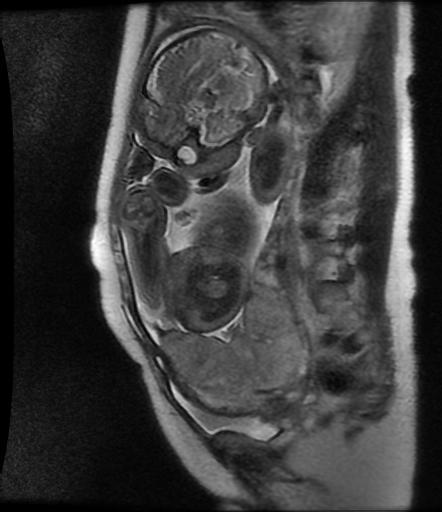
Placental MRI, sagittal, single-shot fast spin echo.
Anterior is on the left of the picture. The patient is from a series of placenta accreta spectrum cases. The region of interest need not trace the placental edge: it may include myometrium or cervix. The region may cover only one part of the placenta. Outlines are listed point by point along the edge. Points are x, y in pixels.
Placental region of interest: outline 280,218 288,288 310,344 300,398 271,416 224,414 201,406 177,383 160,351 158,332 217,338 228,344 244,326 253,265 267,233.
The region is at most about 45% as thick as it is long. From top to bottom the region covers roughly 40% of the picture.